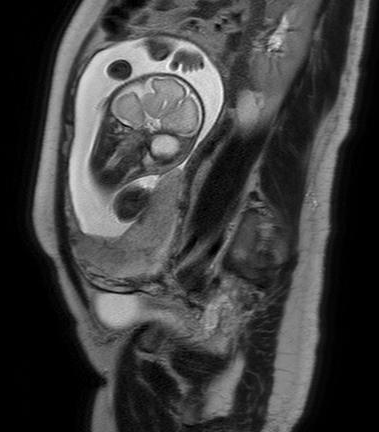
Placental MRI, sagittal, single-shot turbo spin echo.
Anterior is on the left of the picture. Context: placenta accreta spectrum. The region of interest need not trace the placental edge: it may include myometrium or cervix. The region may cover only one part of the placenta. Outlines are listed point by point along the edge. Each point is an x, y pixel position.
From top to bottom the placenta accreta region of interest covers roughly 30% of the picture. It fills about 5% of the picture.
Placenta accreta region of interest: outline (176, 172) (193, 175) (169, 274) (152, 290) (97, 288) (73, 256) (67, 233) (116, 239) (146, 211) (161, 181).